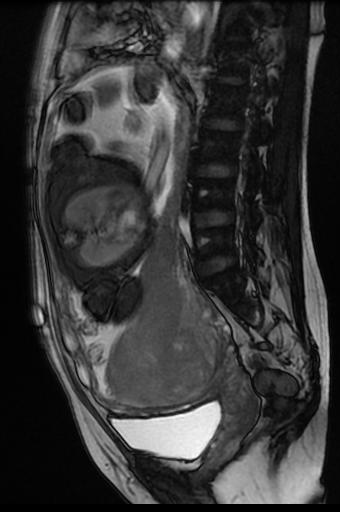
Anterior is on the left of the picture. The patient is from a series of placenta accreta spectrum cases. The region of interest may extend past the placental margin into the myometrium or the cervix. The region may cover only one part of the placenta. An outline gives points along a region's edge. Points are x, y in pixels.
Placental MRI, sagittal, balanced SSFP.
From top to bottom the placental region of interest covers roughly 40% of the picture.
{"placental region of interest": "outline 175,205 196,281 228,323 238,359 204,403 173,414 116,414 107,408 115,396 106,377 110,358 146,297 143,272"}